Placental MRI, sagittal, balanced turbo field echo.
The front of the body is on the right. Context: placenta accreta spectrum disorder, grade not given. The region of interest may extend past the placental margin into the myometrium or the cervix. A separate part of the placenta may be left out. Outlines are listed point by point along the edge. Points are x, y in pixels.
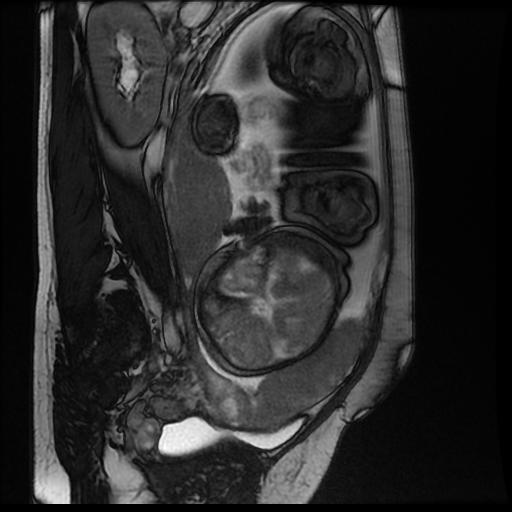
The placenta accreta region of interest takes up about 6% of the picture's area. It spans about 65% of the picture's height.
Placenta accreta region of interest: outline 187,94 173,113 164,212 184,289 193,361 214,422 263,433 304,416 326,399 346,376 362,342 353,322 342,323 313,352 269,378 256,396 224,378 203,357 192,312 192,282 220,236 233,203 217,160 203,154 187,138.